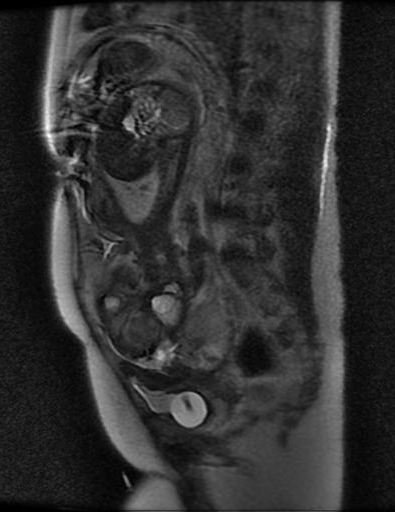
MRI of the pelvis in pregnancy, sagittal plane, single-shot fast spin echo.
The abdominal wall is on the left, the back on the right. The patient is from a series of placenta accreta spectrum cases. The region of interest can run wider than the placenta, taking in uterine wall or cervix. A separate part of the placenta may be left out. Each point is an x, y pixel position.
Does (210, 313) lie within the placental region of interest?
Yes, it is inside.
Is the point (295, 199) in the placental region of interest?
No, it lies outside the region.